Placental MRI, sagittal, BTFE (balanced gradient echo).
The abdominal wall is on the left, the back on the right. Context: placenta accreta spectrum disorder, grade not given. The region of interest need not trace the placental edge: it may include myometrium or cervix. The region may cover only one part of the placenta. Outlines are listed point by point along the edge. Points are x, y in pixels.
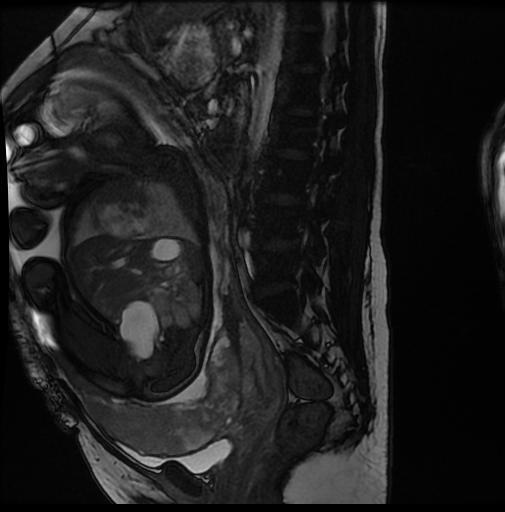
The region of interest for placenta accreta fills about 5% of the picture.
Region of interest for placenta accreta: outline 229,289 285,373 283,401 269,434 222,435 208,447 168,457 138,453 102,431 50,354 99,399 149,406 201,400 210,392 207,366 224,328.